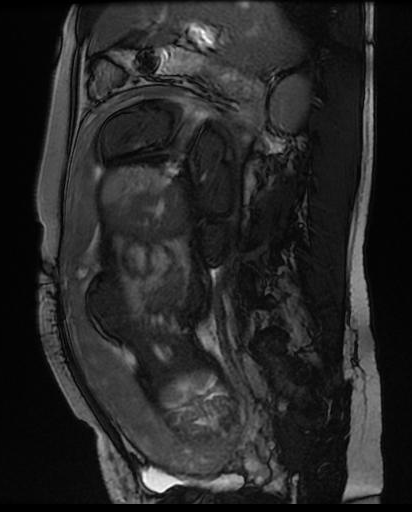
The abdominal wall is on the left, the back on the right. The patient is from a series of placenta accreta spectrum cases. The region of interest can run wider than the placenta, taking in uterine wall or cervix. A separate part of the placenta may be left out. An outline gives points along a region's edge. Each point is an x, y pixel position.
Sagittal MRI of the gravid uterus, balanced steady-state free precession.
Measurements: The placenta accreta region of interest fills about 6% of the picture.
Placenta accreta region of interest: outline 92,123 96,186 77,279 81,305 94,337 121,361 152,416 175,440 193,446 214,445 247,427 230,464 212,481 178,480 150,460 102,406 74,357 62,300 64,201 74,147.